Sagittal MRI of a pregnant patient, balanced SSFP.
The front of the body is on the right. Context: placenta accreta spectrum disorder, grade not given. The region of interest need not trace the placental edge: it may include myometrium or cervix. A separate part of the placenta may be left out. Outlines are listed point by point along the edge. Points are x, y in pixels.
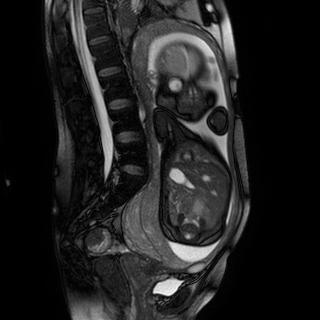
Placenta accreta region of interest: outline 168,18 141,28 130,42 145,102 152,162 150,180 136,192 122,215 124,235 134,252 125,260 126,276 130,286 140,289 162,275 198,272 206,264 180,261 167,247 156,222 159,168 144,77 147,48 160,33 191,32 215,52 218,47 198,25.
From top to bottom the region covers roughly 85% of the picture.